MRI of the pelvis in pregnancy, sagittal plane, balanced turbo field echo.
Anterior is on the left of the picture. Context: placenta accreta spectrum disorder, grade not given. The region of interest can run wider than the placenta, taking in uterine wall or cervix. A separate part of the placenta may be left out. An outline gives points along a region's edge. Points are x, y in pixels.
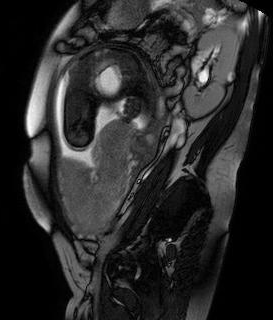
{"placenta accreta region of interest": "outline 163,116 157,149 128,189 110,226 93,238 76,239 57,186 58,161 68,158 92,169 96,163 93,146 99,132 112,122 117,120 142,130"}
The region takes up about 8% of the picture's area. At its thickest the region measures about 40% of its long extent.